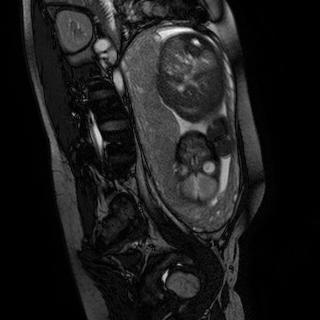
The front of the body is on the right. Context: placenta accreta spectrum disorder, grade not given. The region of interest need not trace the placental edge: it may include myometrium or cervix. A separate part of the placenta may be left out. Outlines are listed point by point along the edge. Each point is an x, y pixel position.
Sagittal MRI of a pregnant patient, balanced turbo field echo.
{"region of interest for placenta accreta": "outline 151,24 137,33 122,59 140,146 160,196 174,216 194,231 212,232 209,212 175,191 170,161 179,124 153,95 152,76 160,39"}
At its thickest the region measures about 20% of its long extent. It takes up about 6% of the picture's area.